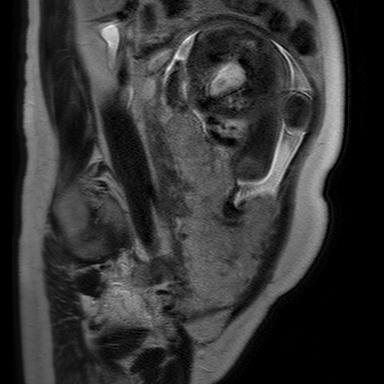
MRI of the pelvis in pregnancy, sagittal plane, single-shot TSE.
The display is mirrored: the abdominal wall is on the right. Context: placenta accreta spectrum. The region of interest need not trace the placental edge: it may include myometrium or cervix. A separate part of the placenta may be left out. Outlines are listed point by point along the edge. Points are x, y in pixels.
Region of interest for placenta accreta: outline 186,111 165,123 155,114 147,117 174,248 174,284 166,297 166,316 174,319 221,311 242,297 267,251 280,202 270,195 252,199 233,216 226,215 224,200 231,177 227,151 214,145.
Measurements: The region fills about 11% of the picture.